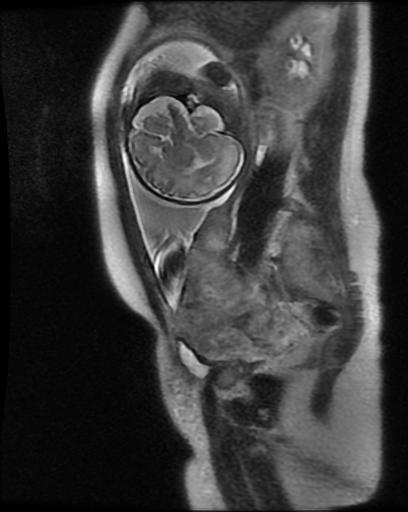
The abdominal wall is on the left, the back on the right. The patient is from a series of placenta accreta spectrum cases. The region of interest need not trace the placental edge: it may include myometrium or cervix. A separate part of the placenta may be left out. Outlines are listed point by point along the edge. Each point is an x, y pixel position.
MRI of the pelvis in pregnancy, sagittal plane, single-shot fast spin echo.
{"placenta accreta region of interest": "outline (227, 204) (229, 256) (258, 287) (264, 339) (255, 358) (206, 364) (177, 340) (177, 319) (195, 238) (208, 211)"}
The region is at most about 55% as thick as it is long. It spans about 30% of the picture's height.